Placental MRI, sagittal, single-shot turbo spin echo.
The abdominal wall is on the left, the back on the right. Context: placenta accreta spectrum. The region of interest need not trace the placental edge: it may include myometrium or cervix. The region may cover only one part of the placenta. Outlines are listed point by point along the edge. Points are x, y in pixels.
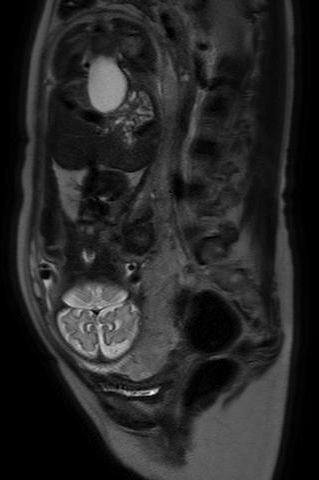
- The placental region of interest is at most about 10% as thick as it is long.
- From top to bottom the region covers roughly 70% of the picture.
Placental region of interest: outline 166,57 170,59 175,81 169,122 173,237 177,274 175,290 177,329 174,351 168,375 147,383 119,384 109,375 129,363 144,335 147,307 142,284 144,268 157,250 164,234 161,197 154,172 163,139 165,106 162,83.